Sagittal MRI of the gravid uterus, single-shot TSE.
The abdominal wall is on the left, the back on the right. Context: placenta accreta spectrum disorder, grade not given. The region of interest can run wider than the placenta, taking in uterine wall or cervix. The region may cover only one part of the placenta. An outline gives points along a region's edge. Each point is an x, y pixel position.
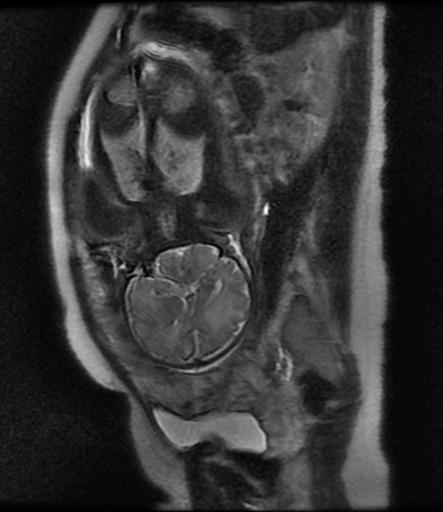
Placental region of interest: outline (79, 241) (102, 279) (136, 357) (182, 374) (206, 374) (225, 366) (261, 324) (265, 345) (262, 362) (269, 375) (284, 386) (286, 407) (277, 414) (206, 411) (183, 416) (156, 402) (92, 332) (77, 256).
From top to bottom the region covers roughly 35% of the picture.